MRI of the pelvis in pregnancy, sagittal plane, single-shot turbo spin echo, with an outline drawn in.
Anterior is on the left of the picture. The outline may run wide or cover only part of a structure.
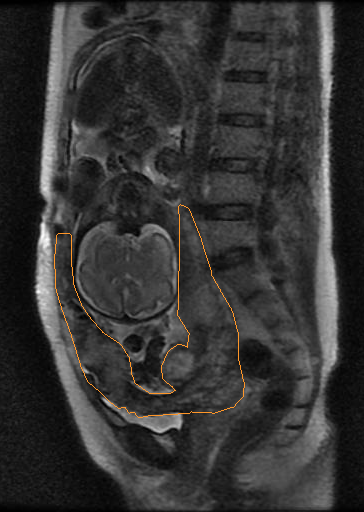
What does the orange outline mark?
The placental region of interest. From top to bottom the region covers roughly 40% of the picture. It takes up about 8% of the picture's area.